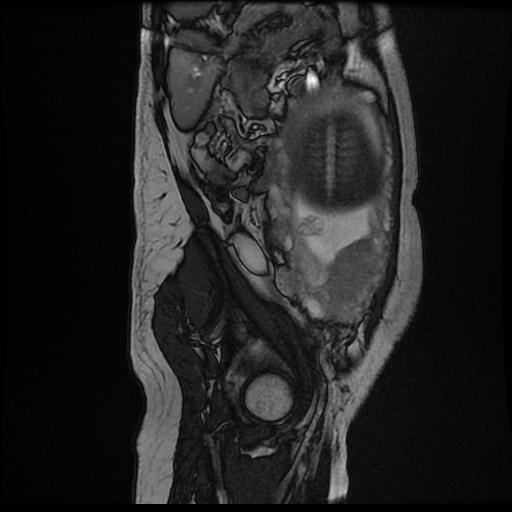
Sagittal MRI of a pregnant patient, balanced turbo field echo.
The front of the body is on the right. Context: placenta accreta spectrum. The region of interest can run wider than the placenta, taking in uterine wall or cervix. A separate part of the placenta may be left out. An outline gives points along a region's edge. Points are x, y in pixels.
{"placental region of interest": "outline (295, 234) (294, 276) (309, 314) (325, 321) (359, 319) (379, 277) (379, 235) (341, 251) (332, 264) (319, 264)"}
The region takes up about 2% of the picture's area. It is at most about 55% as thick as it is long.